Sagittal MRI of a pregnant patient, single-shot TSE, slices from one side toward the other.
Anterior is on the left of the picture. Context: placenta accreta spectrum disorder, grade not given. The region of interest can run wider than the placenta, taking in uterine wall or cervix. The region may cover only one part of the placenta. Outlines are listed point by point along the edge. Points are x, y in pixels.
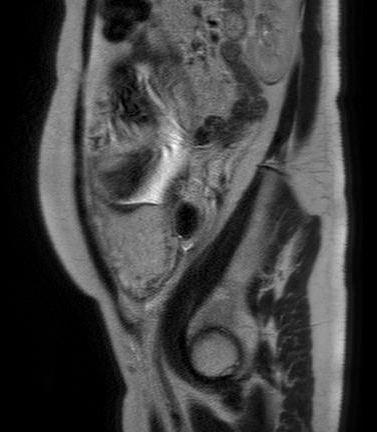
Image 1: region of interest for placenta accreta, outline 97,197 124,212 168,205 177,254 153,294 133,296 111,266 93,233 89,206.
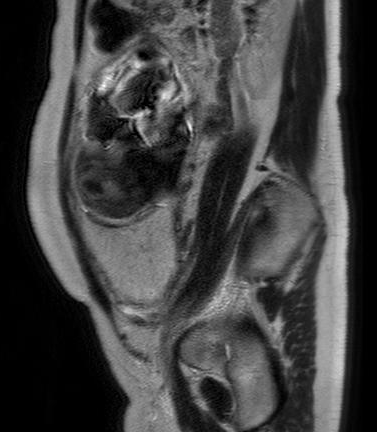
Image 2: region of interest, outline 172,202 177,265 169,292 150,303 122,301 100,274 77,227 75,210 86,221 125,227.
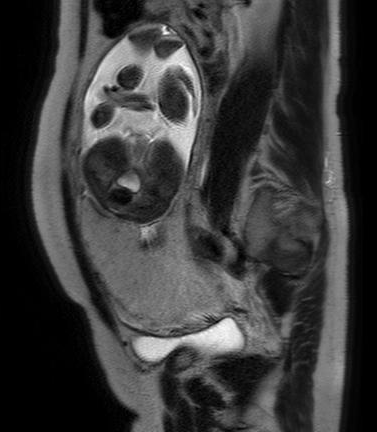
Image 3: region of interest, outline 187,193 193,252 229,293 228,311 197,330 156,335 129,325 106,299 81,248 78,211 84,197 100,215 133,224 144,246 159,248 178,201.
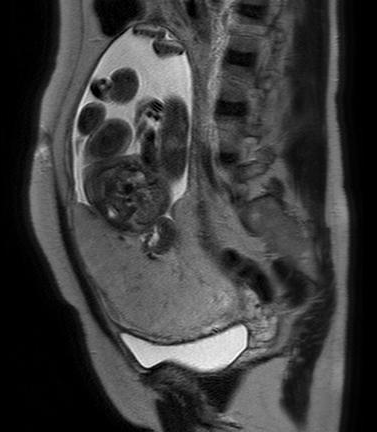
Image 4: region of interest, outline 191,195 202,195 206,248 239,292 236,316 193,338 161,344 123,329 103,309 76,250 70,216 75,203 88,208 110,230 133,238 148,258 157,259 178,236 173,209.
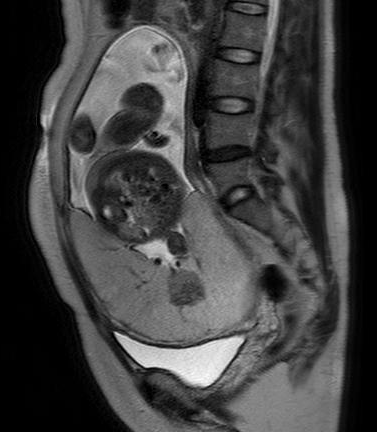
Image 5: region of interest, outline 197,191 213,201 257,266 276,321 261,334 246,329 186,346 147,343 124,333 96,302 65,217 76,209 153,264 182,270 188,256 183,215.
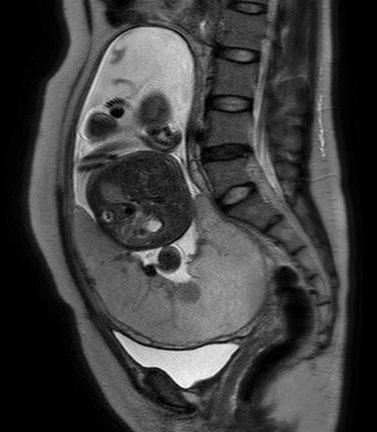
Image 6: region of interest, outline 207,195 216,213 256,237 270,257 278,333 208,340 193,347 146,345 97,301 73,252 74,210 78,206 140,261 146,278 190,282 187,268 199,240 194,201.
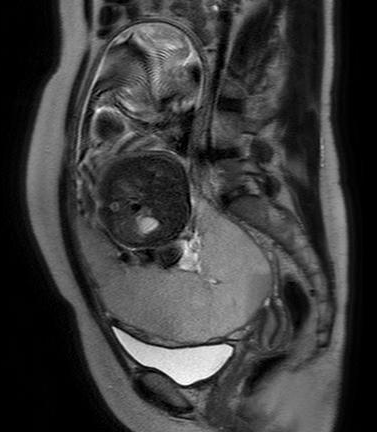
Image 7: region of interest, outline 206,200 265,235 276,250 279,292 288,310 279,348 251,348 244,339 153,345 110,324 99,303 76,242 74,208 123,268 202,272 197,209.
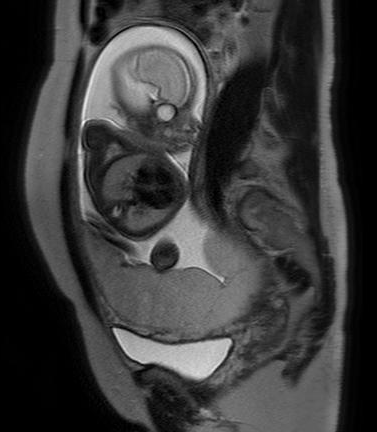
Image 8: region of interest, outline 83,221 126,264 162,273 195,269 220,285 225,280 207,264 206,237 216,231 245,240 260,252 269,283 284,300 278,344 261,347 235,335 170,343 110,321 81,250.
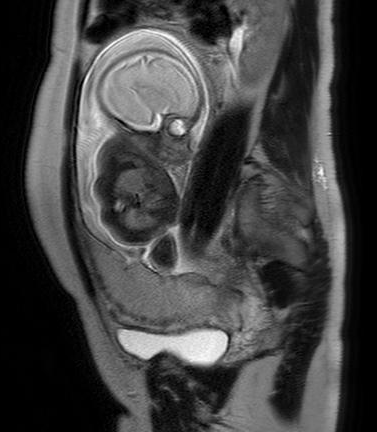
Image 9: region of interest, outline 84,229 113,248 127,269 141,265 162,278 192,272 228,288 238,304 234,317 225,326 181,331 143,330 118,321 99,287.